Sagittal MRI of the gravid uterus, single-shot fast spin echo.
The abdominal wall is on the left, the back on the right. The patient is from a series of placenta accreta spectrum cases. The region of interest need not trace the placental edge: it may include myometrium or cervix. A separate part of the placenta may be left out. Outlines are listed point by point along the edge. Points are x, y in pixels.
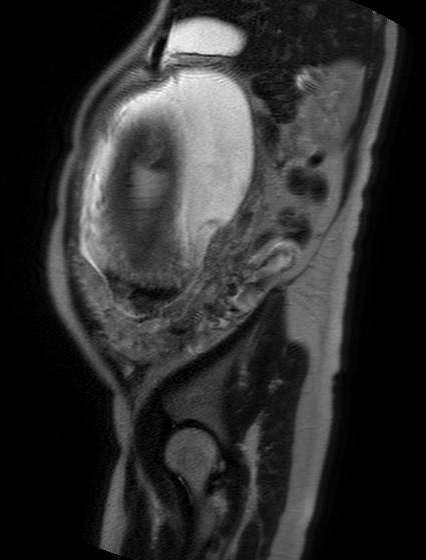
Position of the placenta accreta region of interest: outline 243,219 247,229 235,275 195,342 179,356 160,362 140,362 117,354 89,316 77,290 74,259 78,256 95,271 119,312 155,332 176,323 207,278 205,257 215,237.
- From top to bottom the region covers roughly 25% of the picture.
- It fills about 3% of the picture.